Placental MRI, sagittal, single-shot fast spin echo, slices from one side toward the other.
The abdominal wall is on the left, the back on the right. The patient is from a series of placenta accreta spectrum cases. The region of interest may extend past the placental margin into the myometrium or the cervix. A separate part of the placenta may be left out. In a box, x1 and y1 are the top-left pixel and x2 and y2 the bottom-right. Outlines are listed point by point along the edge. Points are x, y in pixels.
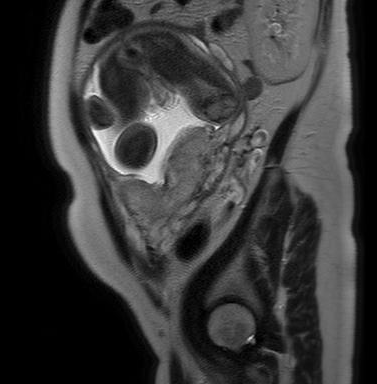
Image 1: placenta accreta region of interest, outline 200,126 229,138 220,175 166,245 155,253 139,252 112,196 115,186 133,180 161,185 175,145 187,130.
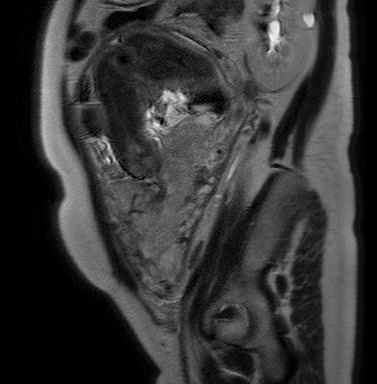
Image 2: region of interest, outline 190,120 228,132 231,143 185,251 183,278 173,295 162,295 141,283 122,256 104,214 94,164 99,161 128,180 155,179 163,166 166,137.
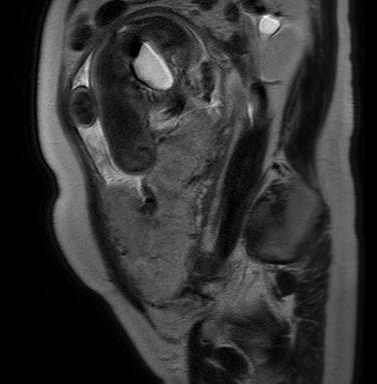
Image 3: region of interest, outline 205,106 234,122 202,222 191,271 193,288 183,300 150,304 137,295 113,257 101,197 106,183 124,186 134,193 138,210 154,217 153,191 145,178 158,144 184,114.
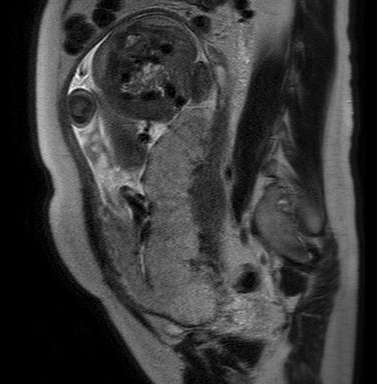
Image 4: region of interest, box x1=99 y1=108 x2=228 y2=326.
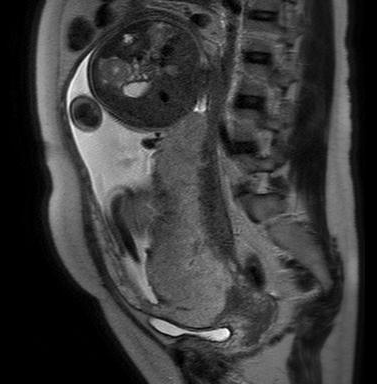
Image 5: region of interest, outline 198,110 216,111 220,189 234,261 246,282 273,300 271,324 254,334 229,325 187,326 152,314 143,301 159,301 149,285 146,254 174,215 159,147 172,126.
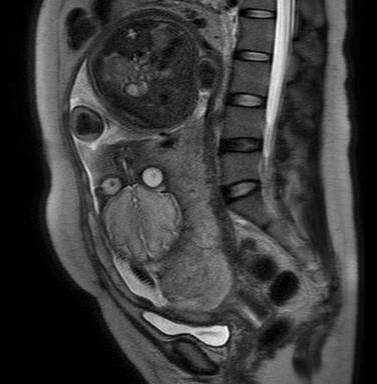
Image 6: region of interest, outline 210,116 220,198 239,269 268,306 264,323 248,330 232,322 196,321 156,309 169,302 161,272 181,251 189,212 172,186 169,171 144,152 145,139 168,144 179,129.
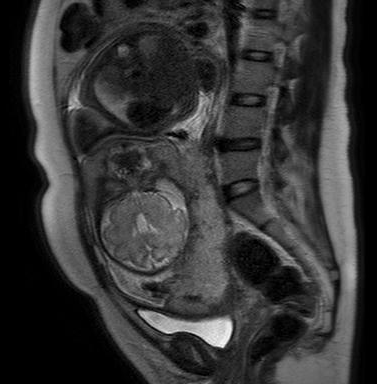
Image 7: region of interest, outline 200,144 211,144 218,193 231,226 224,251 237,290 225,315 207,319 170,314 164,306 167,280 190,234 185,156.
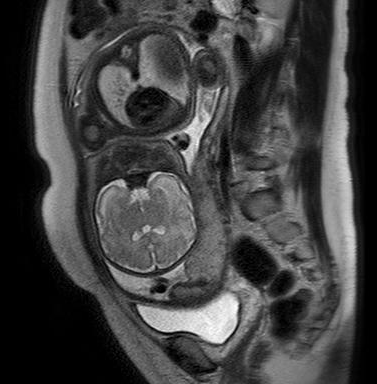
Image 8: region of interest, outline 204,134 210,135 214,175 224,208 228,234 222,277 213,295 173,299 171,294 185,283 185,265 200,241 201,217 196,165 202,151.